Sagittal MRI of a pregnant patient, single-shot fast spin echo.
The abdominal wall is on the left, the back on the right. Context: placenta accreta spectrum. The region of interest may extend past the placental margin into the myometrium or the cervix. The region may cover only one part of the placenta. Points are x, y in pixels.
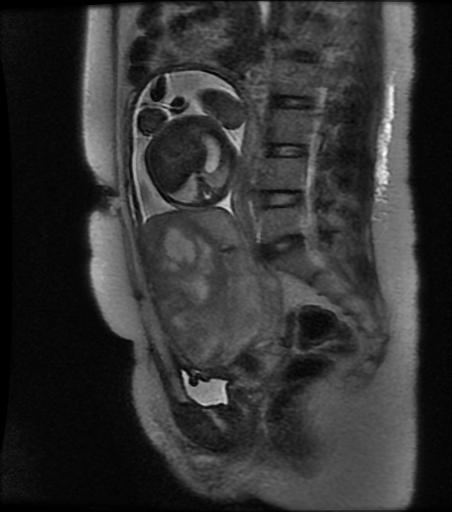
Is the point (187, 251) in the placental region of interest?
Yes, it is inside.
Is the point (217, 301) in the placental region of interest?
Yes.
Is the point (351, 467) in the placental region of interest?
No, it lies outside the region.